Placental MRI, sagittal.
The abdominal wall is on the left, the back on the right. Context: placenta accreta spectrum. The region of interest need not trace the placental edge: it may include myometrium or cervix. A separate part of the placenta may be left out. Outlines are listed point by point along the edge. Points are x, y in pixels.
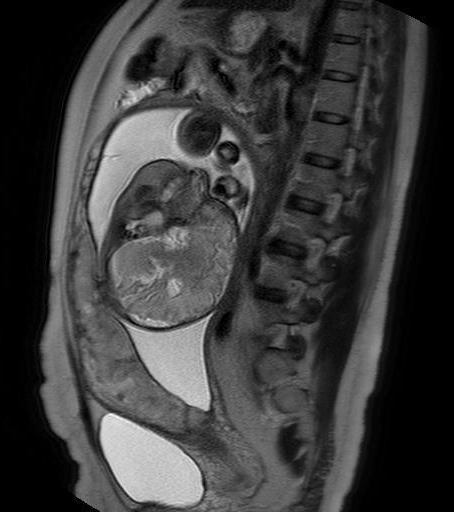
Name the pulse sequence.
Single-shot turbo spin echo (ssh-TSE).
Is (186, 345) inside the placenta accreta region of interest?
No.
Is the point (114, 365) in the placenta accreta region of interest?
Yes, it is inside.
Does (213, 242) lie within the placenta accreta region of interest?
No.
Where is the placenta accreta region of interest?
Placenta accreta region of interest: outline 85,214 95,246 92,279 100,303 128,338 137,363 166,393 193,409 207,412 216,392 259,463 258,488 241,499 216,487 178,443 120,414 89,390 80,367 68,301 70,243.